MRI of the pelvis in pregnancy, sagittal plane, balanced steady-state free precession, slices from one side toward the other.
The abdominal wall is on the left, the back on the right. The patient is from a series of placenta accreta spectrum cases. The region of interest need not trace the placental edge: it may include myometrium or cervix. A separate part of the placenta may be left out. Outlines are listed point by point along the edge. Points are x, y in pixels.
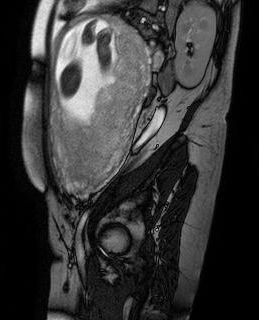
Image 1: region of interest for placenta accreta, outline (112, 15) (134, 27) (142, 37) (150, 53) (151, 77) (120, 168) (87, 200) (69, 201) (53, 176) (49, 157) (50, 94) (53, 90) (66, 128) (91, 124) (95, 97) (114, 82) (119, 64).
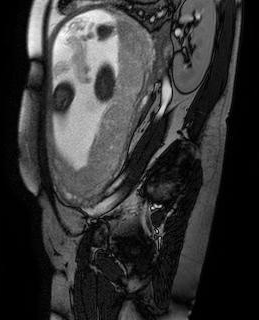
Image 2: region of interest, outline (121, 11) (140, 23) (154, 42) (153, 102) (134, 130) (119, 171) (100, 201) (89, 206) (68, 205) (59, 198) (53, 184) (48, 141) (71, 170) (82, 172) (89, 166) (88, 157) (119, 86).
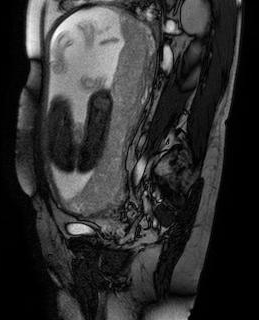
Image 3: region of interest, outline (132, 14) (149, 25) (156, 67) (149, 99) (128, 148) (124, 168) (127, 194) (119, 210) (122, 222) (111, 229) (79, 219) (64, 208) (86, 190) (108, 146) (115, 73) (125, 42) (125, 17).
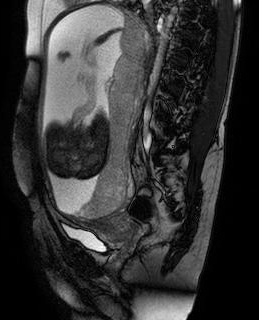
Image 4: region of interest, outline (126, 11) (141, 17) (152, 33) (150, 78) (131, 151) (134, 192) (127, 208) (130, 217) (149, 227) (134, 247) (113, 247) (69, 217) (79, 214) (92, 199) (110, 155) (109, 89) (122, 55).
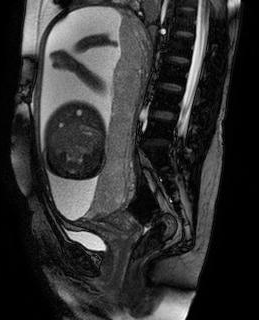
Image 5: region of interest, outline (123, 7) (140, 19) (152, 52) (136, 126) (133, 166) (137, 186) (127, 207) (129, 216) (141, 225) (134, 244) (116, 244) (73, 223) (91, 209) (99, 177) (110, 157) (113, 82) (121, 58).
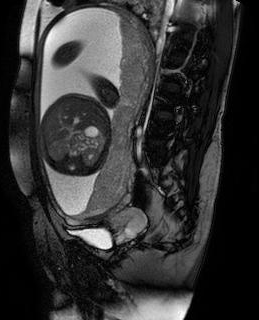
Image 6: region of interest, outline (127, 11) (145, 26) (153, 51) (148, 88) (134, 132) (131, 189) (127, 198) (129, 206) (144, 213) (144, 224) (129, 231) (115, 230) (104, 224) (70, 224) (66, 221) (67, 218) (82, 215) (86, 210) (96, 181) (108, 162) (112, 149) (113, 123) (123, 94) (121, 14).
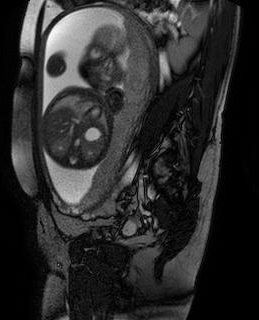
Image 7: region of interest, outline (125, 8) (139, 19) (151, 35) (157, 58) (157, 82) (141, 116) (127, 161) (105, 198) (93, 209) (79, 216) (71, 213) (90, 192) (94, 176) (110, 152) (116, 120) (128, 97) (127, 75) (132, 45).
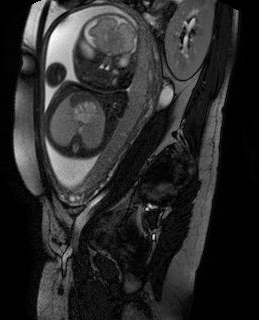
Image 8: region of interest, outline (141, 19) (153, 35) (160, 51) (161, 90) (156, 108) (131, 141) (111, 179) (99, 193) (86, 203) (68, 204) (81, 191) (86, 177) (101, 156) (119, 120) (129, 108) (132, 85) (140, 61).
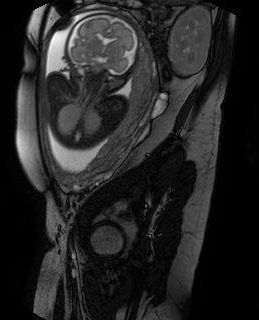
Image 9: region of interest, outline (143, 29) (153, 49) (158, 75) (159, 89) (152, 109) (128, 155) (116, 170) (86, 192) (67, 194) (54, 172) (54, 162) (67, 173) (83, 171) (124, 121) (131, 105) (134, 78) (143, 56).
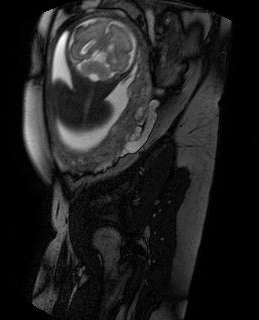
Image 10: region of interest, outline (147, 44) (152, 79) (151, 98) (147, 112) (131, 134) (123, 154) (115, 165) (98, 173) (85, 174) (75, 179) (70, 173) (61, 170) (56, 161) (52, 150) (50, 121) (56, 137) (63, 147) (73, 152) (86, 152) (95, 148) (108, 136) (115, 123) (127, 109) (130, 102) (130, 86) (137, 78) (141, 54).